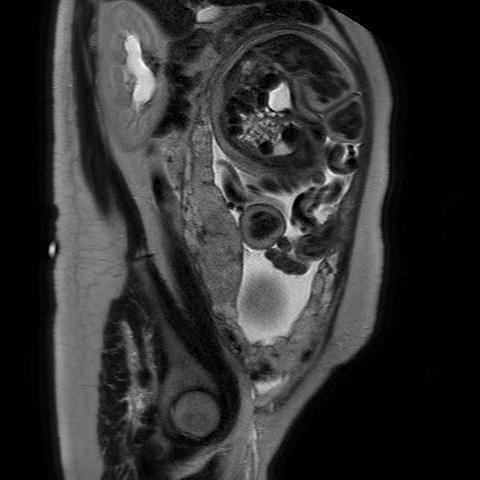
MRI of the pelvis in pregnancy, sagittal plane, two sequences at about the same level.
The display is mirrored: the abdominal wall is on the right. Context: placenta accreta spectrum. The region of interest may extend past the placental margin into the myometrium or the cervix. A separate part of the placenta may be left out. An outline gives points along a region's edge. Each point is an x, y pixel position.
Image 1, single-shot turbo spin echo: region of interest for placenta accreta, outline (202, 113) (191, 131) (183, 160) (185, 236) (229, 345) (254, 378) (266, 381) (286, 375) (306, 359) (324, 320) (329, 265) (321, 267) (313, 279) (311, 297) (295, 332) (264, 348) (250, 348) (240, 336) (235, 319) (241, 261) (238, 226) (208, 171) (209, 132).
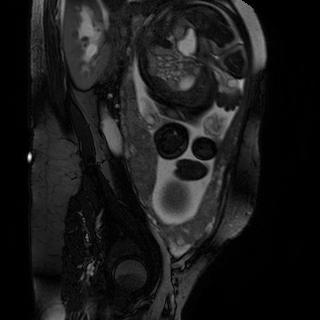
Image 2, balanced turbo field echo: region of interest, outline (129, 70) (124, 73) (121, 86) (121, 117) (128, 172) (135, 194) (164, 236) (169, 251) (178, 257) (201, 242) (213, 227) (220, 199) (222, 172) (216, 161) (200, 207) (188, 222) (178, 226) (164, 225) (157, 218) (152, 205) (156, 155) (147, 126) (137, 108).